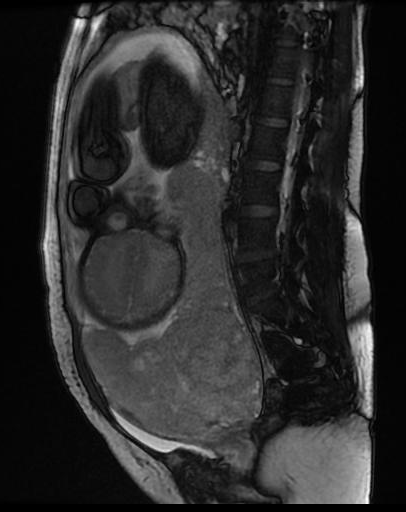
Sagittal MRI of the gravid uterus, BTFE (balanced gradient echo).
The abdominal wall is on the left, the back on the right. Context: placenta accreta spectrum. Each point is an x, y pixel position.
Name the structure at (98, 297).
Fetal brain.
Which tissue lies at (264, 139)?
Maternal vertebral body.
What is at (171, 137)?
Fetal trunk.